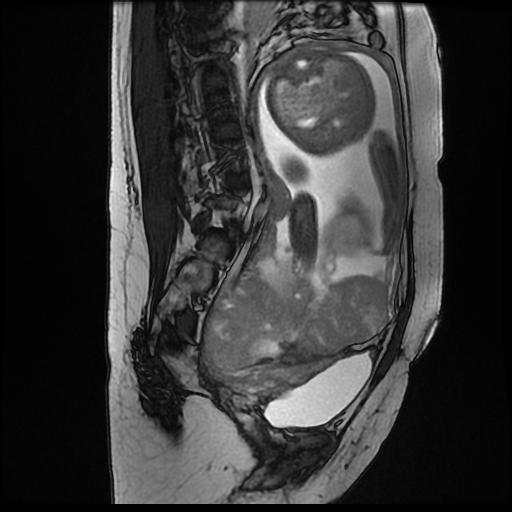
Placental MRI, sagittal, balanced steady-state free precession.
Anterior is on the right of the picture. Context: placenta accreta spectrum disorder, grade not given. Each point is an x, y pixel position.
Position of the maternal vertebral body: (215, 77).
Position of the amniotic fluid: (359, 180).
Position of the fetal limb: (348, 233).
Position of the placenta: (295, 355).
Position of the subcutaneous fat: (206, 466).